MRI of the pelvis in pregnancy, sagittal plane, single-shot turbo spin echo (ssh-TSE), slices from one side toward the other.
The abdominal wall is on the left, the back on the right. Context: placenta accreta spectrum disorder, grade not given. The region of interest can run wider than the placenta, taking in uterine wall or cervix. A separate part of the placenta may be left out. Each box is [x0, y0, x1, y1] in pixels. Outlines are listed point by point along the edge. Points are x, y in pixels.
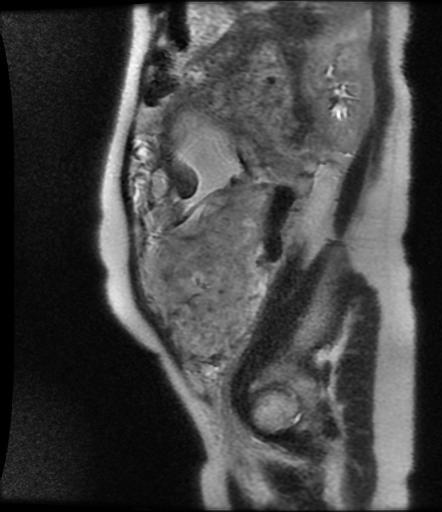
Image 1: region of interest for placenta accreta, box [138, 185, 269, 362].
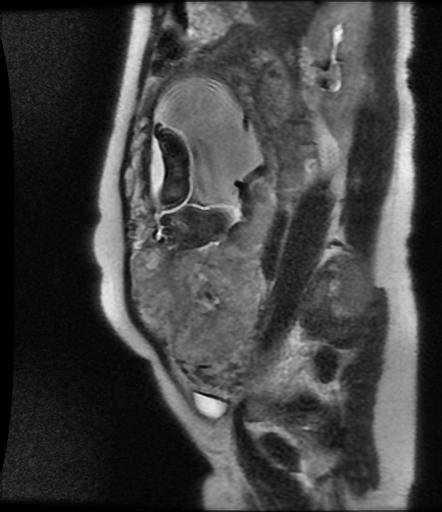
Image 2: region of interest, outline 275,171 278,205 266,236 265,305 253,354 234,392 200,385 134,309 130,266 136,252 208,253 224,246 247,221 244,203 253,188.
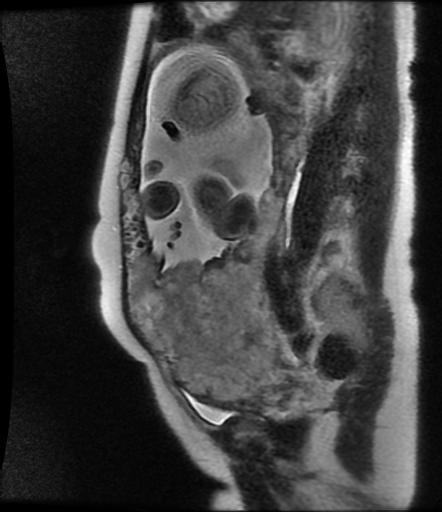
Image 3: region of interest, outline 270,188 281,200 265,255 264,292 297,362 289,393 267,408 196,399 126,315 131,253 137,245 153,256 153,280 160,283 183,261 204,273 228,265 251,237.
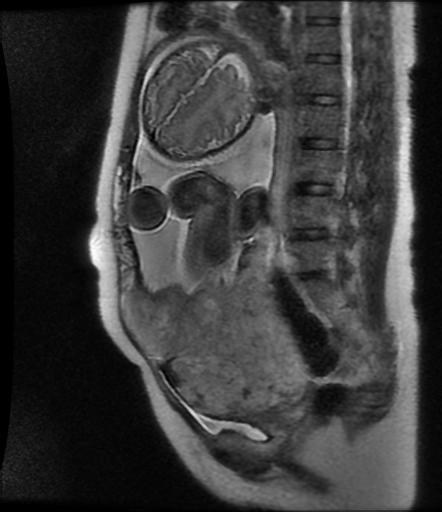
Image 4: region of interest, outline 265,229 274,231 275,243 269,287 306,371 304,394 259,421 201,415 137,347 118,310 136,284 151,299 178,285 187,296 204,282 233,289 244,254.
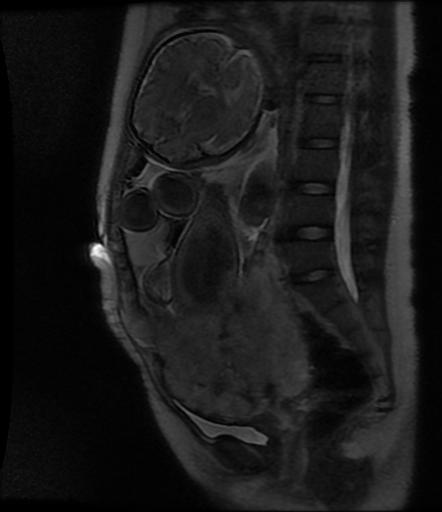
Image 5: region of interest, outline 278,212 277,253 312,374 306,391 289,404 304,415 297,432 285,438 192,409 123,328 121,312 127,292 157,317 207,317 230,309 263,229.
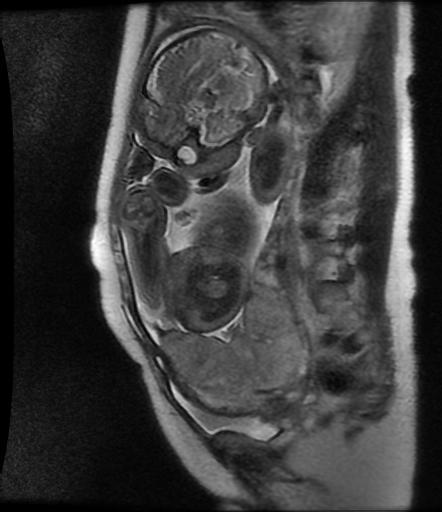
Image 6: region of interest, outline 280,218 288,288 310,344 300,398 271,416 224,414 201,406 177,383 160,351 158,332 217,338 228,344 244,326 253,265 267,233.
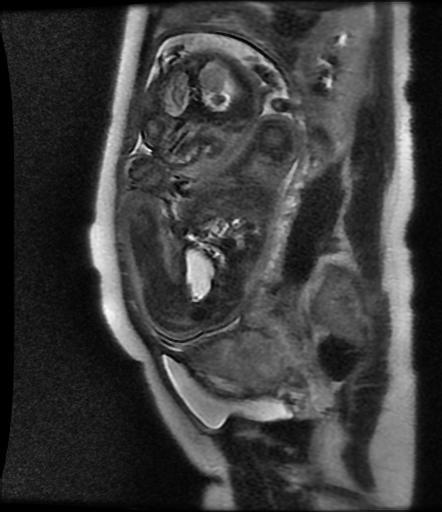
Image 7: region of interest, outline 271,267 281,267 300,373 278,391 229,397 200,382 185,359 236,328.